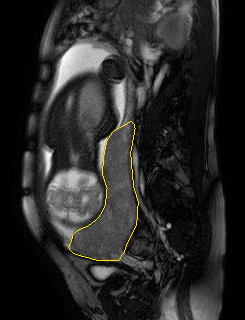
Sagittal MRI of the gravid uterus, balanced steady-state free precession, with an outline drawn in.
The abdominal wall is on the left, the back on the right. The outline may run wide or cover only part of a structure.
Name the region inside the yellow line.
The placental region of interest. It is at most about 30% as thick as it is long.